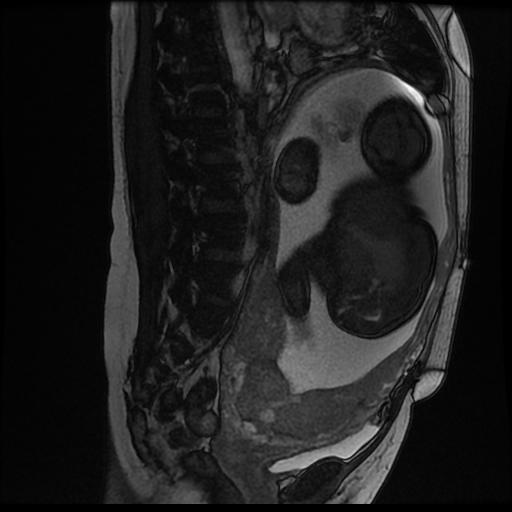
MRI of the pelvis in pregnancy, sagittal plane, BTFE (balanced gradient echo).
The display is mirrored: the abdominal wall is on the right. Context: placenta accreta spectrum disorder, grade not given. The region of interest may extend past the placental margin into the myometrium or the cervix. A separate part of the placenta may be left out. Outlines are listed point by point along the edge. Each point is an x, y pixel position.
From top to bottom the placental region of interest covers roughly 45% of the picture.
{"placental region of interest": "outline (454, 230) (414, 338) (361, 380) (298, 397) (287, 392) (275, 361) (283, 319) (274, 260) (264, 251) (255, 258) (220, 357) (219, 421) (211, 443) (227, 470) (250, 470) (338, 441) (386, 402) (424, 347) (453, 255)"}